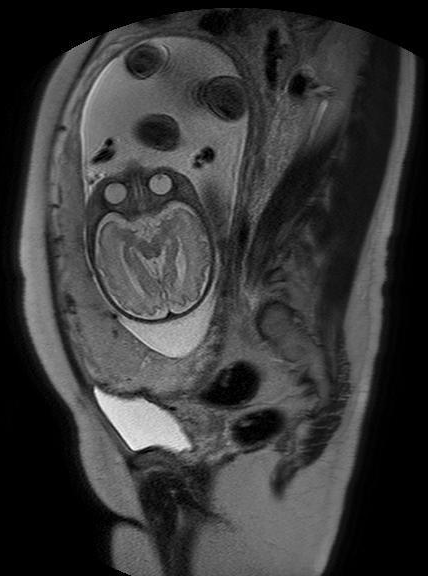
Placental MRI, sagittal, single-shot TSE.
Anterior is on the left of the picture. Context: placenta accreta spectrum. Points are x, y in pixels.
Fetal limb: (229, 100).
Fetal face or neck: (140, 200).
Placenta: (165, 377).
Rectum or sigmoid colon: (231, 388).
Maternal bladder: (140, 426).
Pubic bone: (186, 491).
Subcutaneous fat: (259, 536).